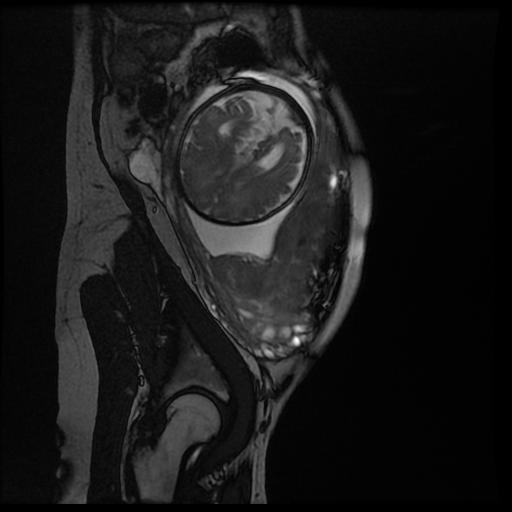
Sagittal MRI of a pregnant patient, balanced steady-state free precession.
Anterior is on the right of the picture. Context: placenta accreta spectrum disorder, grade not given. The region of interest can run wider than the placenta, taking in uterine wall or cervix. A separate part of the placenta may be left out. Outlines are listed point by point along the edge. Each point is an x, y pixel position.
The region of interest for placenta accreta spans about 50% of the picture's height. At its thickest the region measures about 35% of its long extent.
Region of interest for placenta accreta: outline 318,100 307,186 270,261 212,257 196,266 207,309 261,360 298,351 312,331 311,286 331,241 341,184 335,120.